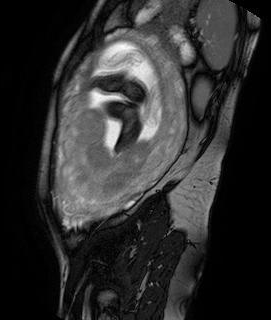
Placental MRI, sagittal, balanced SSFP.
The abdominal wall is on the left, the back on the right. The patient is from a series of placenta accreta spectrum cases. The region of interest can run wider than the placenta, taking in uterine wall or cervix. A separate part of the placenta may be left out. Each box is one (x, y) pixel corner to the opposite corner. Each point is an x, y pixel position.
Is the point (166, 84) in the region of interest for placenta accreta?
No.
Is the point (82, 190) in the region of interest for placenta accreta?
Yes, it lies within the region.
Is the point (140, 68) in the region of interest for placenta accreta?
No, it lies outside the region.
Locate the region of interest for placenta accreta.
Region of interest for placenta accreta: box (55, 106) to (152, 225).